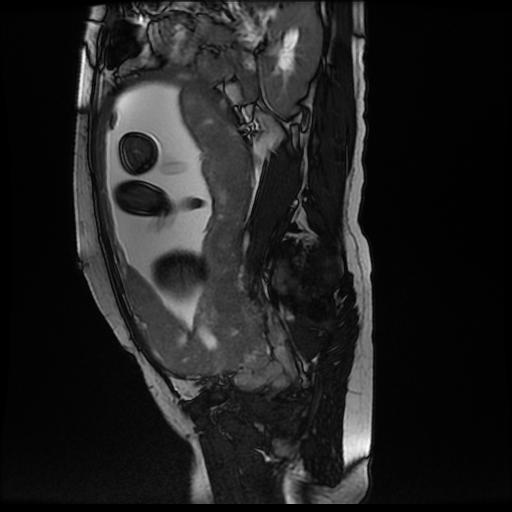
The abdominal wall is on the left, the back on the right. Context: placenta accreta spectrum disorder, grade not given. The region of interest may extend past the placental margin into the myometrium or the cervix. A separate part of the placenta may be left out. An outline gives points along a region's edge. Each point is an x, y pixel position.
Sagittal MRI of the gravid uterus, balanced SSFP.
Position of the region of interest for placenta accreta: outline 189,85 208,85 225,94 248,134 252,179 238,266 261,310 269,344 264,366 252,374 224,372 193,377 167,368 153,356 135,327 118,279 124,263 152,288 164,311 192,334 207,285 209,272 202,251 215,203 204,177 204,150 182,111 182,94.
From top to bottom the region covers roughly 55% of the picture. It takes up about 7% of the picture's area.